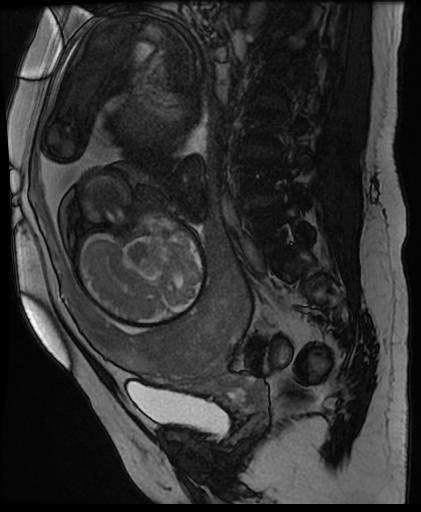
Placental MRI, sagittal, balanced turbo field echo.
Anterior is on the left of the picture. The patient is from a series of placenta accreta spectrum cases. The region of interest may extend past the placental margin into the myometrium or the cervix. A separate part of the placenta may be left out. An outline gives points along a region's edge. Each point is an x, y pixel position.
Region of interest for placenta accreta: outline 36,157 48,223 69,285 108,322 132,335 185,319 202,300 210,275 206,219 215,191 219,218 250,304 230,360 236,372 263,378 258,406 239,418 192,393 146,382 93,343 63,299 59,271 37,216 33,202.
The region spans about 50% of the picture's height. It takes up about 7% of the picture's area.